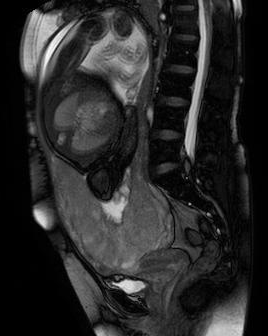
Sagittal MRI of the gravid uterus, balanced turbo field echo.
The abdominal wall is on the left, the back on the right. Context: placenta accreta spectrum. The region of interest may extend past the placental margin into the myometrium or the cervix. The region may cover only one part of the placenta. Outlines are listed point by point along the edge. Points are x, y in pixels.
The placenta accreta region of interest spans about 60% of the picture's height. It takes up about 12% of the picture's area.
Position of the placenta accreta region of interest: outline (148, 74) (145, 170) (148, 182) (161, 191) (169, 206) (174, 231) (165, 250) (183, 249) (189, 257) (185, 271) (169, 282) (96, 273) (64, 226) (52, 187) (53, 159) (57, 158) (82, 177) (106, 219) (121, 226) (140, 146) (137, 99).